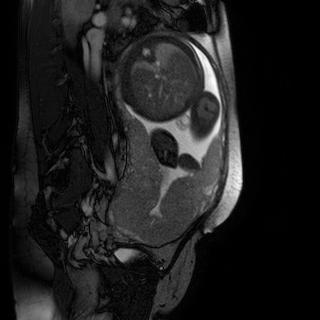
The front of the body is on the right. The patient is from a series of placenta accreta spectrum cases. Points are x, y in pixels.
MRI of the pelvis in pregnancy, sagittal plane, balanced turbo field echo.
Maternal bowel: (195, 21).
Fetal brain: (129, 95) and (157, 104).
Placenta: (200, 201) and (164, 231).
Pubic bone: (132, 286).
Subcutaneous fat: (165, 291).
Gluteal muscle: (67, 301).